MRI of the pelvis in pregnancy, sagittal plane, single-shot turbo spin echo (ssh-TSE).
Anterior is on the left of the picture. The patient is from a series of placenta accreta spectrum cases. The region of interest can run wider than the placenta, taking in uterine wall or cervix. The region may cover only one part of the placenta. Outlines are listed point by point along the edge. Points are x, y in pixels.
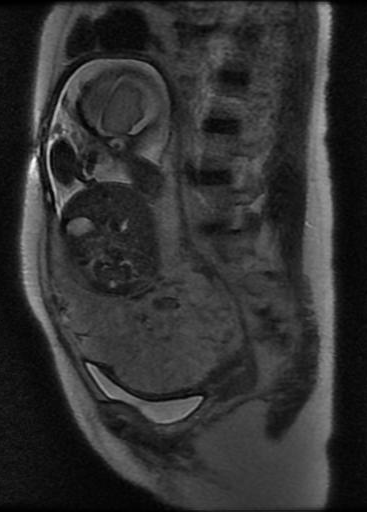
From top to bottom the placental region of interest covers roughly 50% of the picture. It fills about 12% of the picture.
Position of the placental region of interest: outline 173,129 185,227 240,312 252,357 248,381 223,393 158,397 132,391 77,348 62,327 47,278 52,219 79,290 125,301 162,284 161,159.